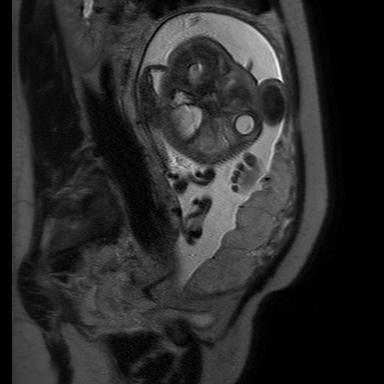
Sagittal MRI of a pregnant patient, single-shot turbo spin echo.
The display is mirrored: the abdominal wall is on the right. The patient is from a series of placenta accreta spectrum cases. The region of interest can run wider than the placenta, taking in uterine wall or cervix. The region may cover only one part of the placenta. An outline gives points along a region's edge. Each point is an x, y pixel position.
Region of interest for placenta accreta: outline 284,131 279,134 265,187 245,202 237,220 240,227 224,236 221,250 196,272 183,290 184,296 242,285 267,264 292,230 297,205 298,161 295,142.
- The region is at most about 30% as thick as it is long.